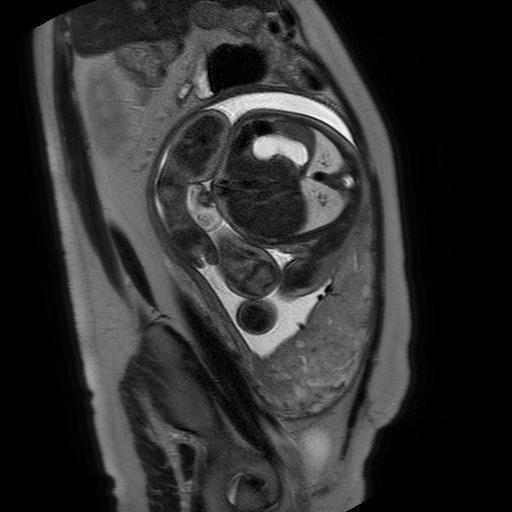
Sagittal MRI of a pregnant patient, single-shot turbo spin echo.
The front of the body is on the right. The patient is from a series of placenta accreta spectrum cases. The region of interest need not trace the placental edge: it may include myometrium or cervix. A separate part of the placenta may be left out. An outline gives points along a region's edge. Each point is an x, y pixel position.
The region of interest for placenta accreta is at most about 35% as thick as it is long. It fills about 5% of the picture.
Position of the region of interest for placenta accreta: outline (366, 210) (330, 296) (309, 321) (268, 361) (244, 347) (245, 368) (267, 406) (314, 416) (354, 379) (376, 296) (376, 214).